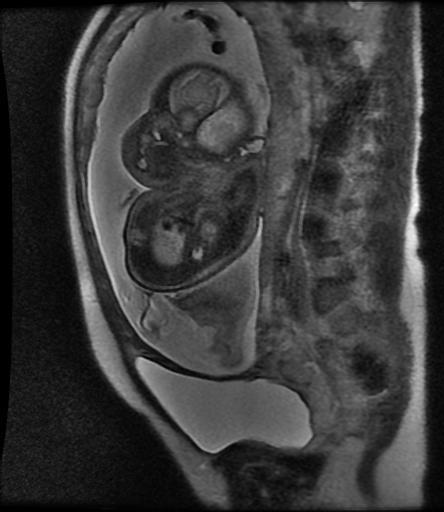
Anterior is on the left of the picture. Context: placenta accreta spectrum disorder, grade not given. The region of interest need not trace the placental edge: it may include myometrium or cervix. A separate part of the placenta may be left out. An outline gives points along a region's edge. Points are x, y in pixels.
Sagittal MRI of the gravid uterus, single-shot turbo spin echo (ssh-TSE).
- The region of interest for placenta accreta spans about 70% of the picture's height.
Region of interest for placenta accreta: outline 276,12 298,39 310,78 314,146 289,235 297,313 322,363 320,379 304,382 266,375 258,350 265,179 274,104 254,30 245,17.